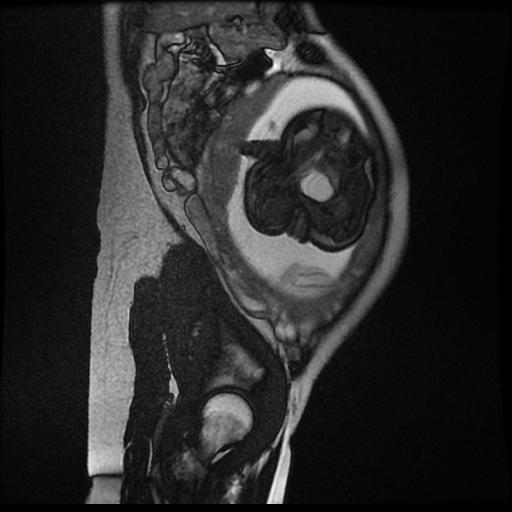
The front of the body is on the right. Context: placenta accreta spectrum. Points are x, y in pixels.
Sagittal MRI of a pregnant patient, balanced turbo field echo.
Position of the maternal bowel: (155, 85).
Position of the amniotic fluid: (297, 94).
Position of the placenta: (239, 122).
Position of the subcutaneous fat: (136, 236) and (113, 292).
Position of the gluteal muscle: (173, 319) and (149, 384).